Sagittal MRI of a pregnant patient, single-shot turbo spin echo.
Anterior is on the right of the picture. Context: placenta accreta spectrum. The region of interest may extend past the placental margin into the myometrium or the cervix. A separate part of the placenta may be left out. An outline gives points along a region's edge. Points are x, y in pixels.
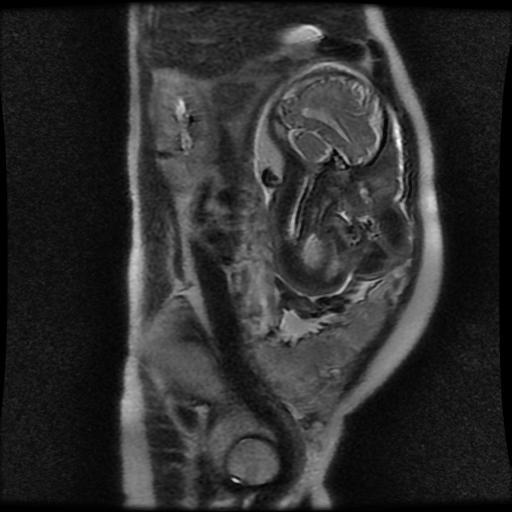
Placental region of interest: outline 244,160 230,263 241,343 260,381 313,413 371,348 393,307 399,275 381,281 339,326 289,349 275,344 267,326 278,297 275,265 260,190.
From top to bottom the region covers roughly 50% of the picture.